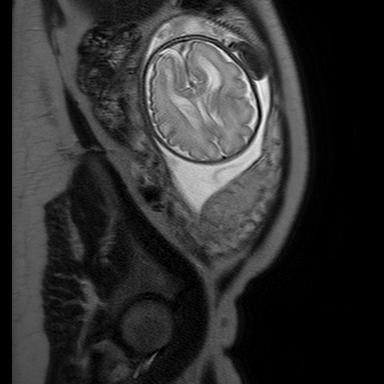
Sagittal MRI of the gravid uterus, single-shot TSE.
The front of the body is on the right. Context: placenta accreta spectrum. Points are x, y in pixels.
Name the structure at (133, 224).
Iliopsoas muscle.
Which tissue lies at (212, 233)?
Placenta.
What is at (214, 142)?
Fetal brain.
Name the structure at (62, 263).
Gluteal muscle.
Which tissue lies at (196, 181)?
Amniotic fluid.